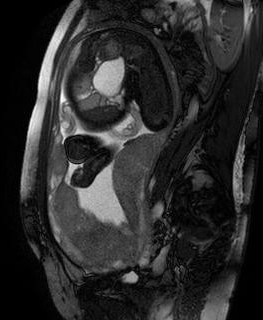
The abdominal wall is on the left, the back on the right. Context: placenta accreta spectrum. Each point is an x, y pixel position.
Sagittal MRI of a pregnant patient, BTFE (balanced gradient echo).
Maternal bowel: (189, 51).
Maternal kidney: (224, 56).
Fetal limb: (152, 57).
Fetal trunk: (108, 77).
Placenta: (70, 210) and (98, 234).
Gluteal muscle: (194, 288).
Pubic bone: (87, 294).